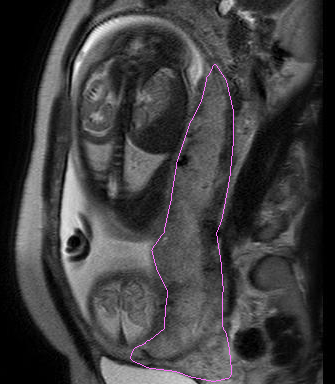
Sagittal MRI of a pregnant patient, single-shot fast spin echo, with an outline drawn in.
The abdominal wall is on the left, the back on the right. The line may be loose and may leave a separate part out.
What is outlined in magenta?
The placental region of interest. It fills about 12% of the picture. It spans about 80% of the picture's height.